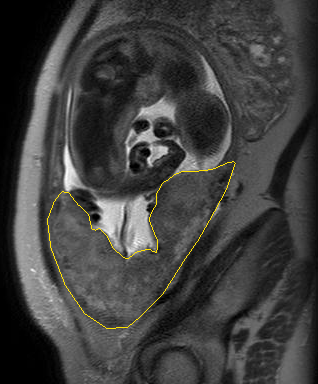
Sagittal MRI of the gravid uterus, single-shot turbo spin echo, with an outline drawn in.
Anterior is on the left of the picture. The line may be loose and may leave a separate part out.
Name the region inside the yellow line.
The placental region of interest. It fills about 11% of the picture. From top to bottom the region covers roughly 40% of the picture.